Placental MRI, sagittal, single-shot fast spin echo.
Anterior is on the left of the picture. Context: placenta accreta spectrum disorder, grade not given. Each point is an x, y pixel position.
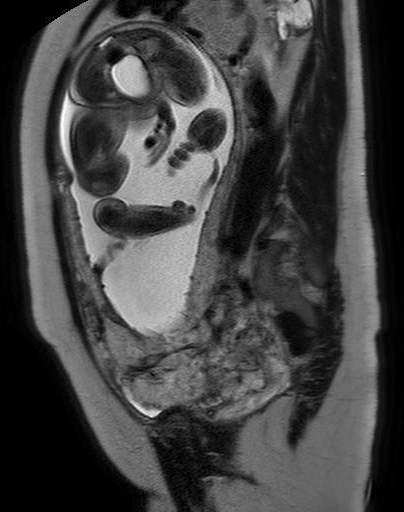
Position of the maternal bowel: (221, 36).
Position of the iliopsoas muscle: (259, 183).
Position of the paraspinal muscle: (311, 184).
Position of the amniotic fluid: (151, 185) and (127, 265).
Position of the hip bone: (271, 284).
Position of the placenta: (236, 351) and (146, 366).
Position of the hip or thigh muscle: (186, 460).